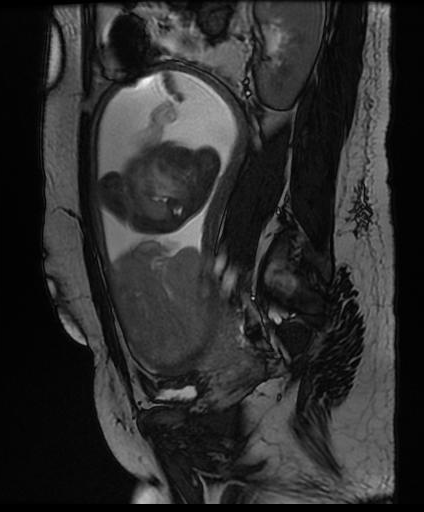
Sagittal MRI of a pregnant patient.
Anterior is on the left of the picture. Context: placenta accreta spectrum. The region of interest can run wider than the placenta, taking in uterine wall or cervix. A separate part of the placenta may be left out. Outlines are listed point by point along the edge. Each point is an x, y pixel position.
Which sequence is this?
Balanced turbo field echo.
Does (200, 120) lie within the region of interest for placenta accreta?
No.
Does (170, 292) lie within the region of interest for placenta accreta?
Yes, it lies within the region.
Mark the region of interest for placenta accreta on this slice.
Region of interest for placenta accreta: outline 151,242 169,257 193,249 210,263 222,301 216,332 188,374 158,376 146,369 126,344 110,296 103,267.